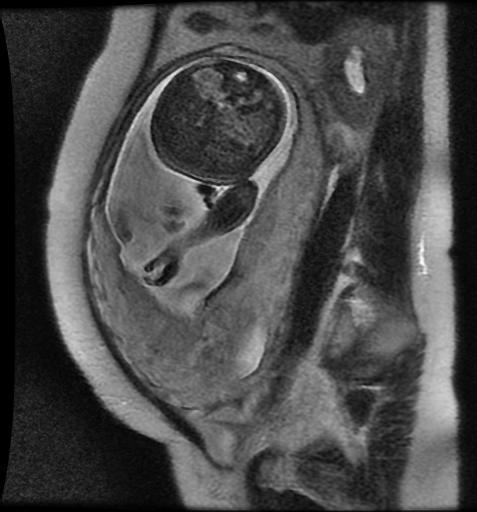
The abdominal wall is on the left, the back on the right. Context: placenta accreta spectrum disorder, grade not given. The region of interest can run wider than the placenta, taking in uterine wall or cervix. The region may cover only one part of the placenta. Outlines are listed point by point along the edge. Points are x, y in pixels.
Sagittal MRI of the gravid uterus, single-shot fast spin echo.
- The region of interest for placenta accreta fills about 10% of the picture.
Region of interest for placenta accreta: outline (305, 99) (322, 135) (322, 159) (272, 372) (250, 420) (180, 406) (138, 375) (108, 332) (90, 274) (93, 234) (104, 229) (122, 264) (166, 308) (203, 322) (234, 375) (250, 372) (267, 323) (258, 312) (208, 298) (229, 275) (253, 212) (295, 151).